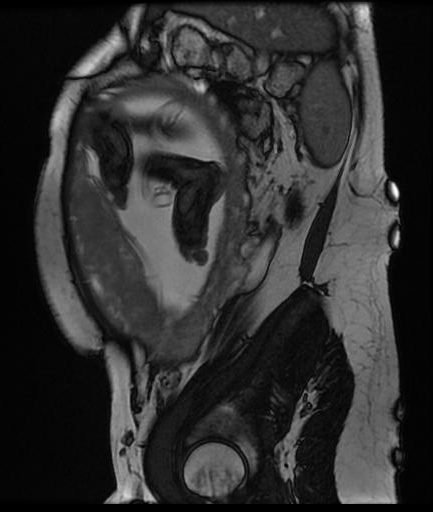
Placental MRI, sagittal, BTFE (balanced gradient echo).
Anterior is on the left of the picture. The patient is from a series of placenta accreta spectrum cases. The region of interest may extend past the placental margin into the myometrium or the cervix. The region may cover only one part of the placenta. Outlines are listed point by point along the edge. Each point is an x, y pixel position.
The region of interest for placenta accreta takes up about 6% of the picture's area. From top to bottom the region covers roughly 40% of the picture.
Region of interest for placenta accreta: outline (236, 152) (249, 180) (240, 277) (188, 358) (148, 358) (144, 347) (126, 337) (99, 300) (83, 265) (73, 203) (77, 155) (140, 259) (144, 281) (158, 308) (172, 321) (185, 318) (217, 257) (228, 219) (228, 179).